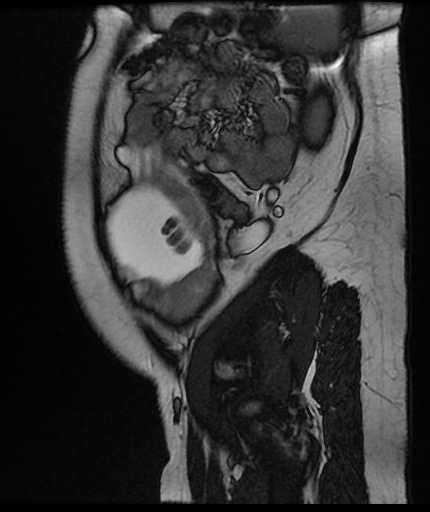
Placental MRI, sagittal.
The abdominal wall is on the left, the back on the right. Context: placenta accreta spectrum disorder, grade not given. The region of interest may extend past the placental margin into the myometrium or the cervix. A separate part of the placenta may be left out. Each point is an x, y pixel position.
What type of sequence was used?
Balanced turbo field echo.
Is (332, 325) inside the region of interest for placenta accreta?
No, it is outside.
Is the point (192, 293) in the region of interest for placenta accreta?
Yes, it lies within the region.
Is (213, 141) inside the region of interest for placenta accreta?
No, it lies outside the region.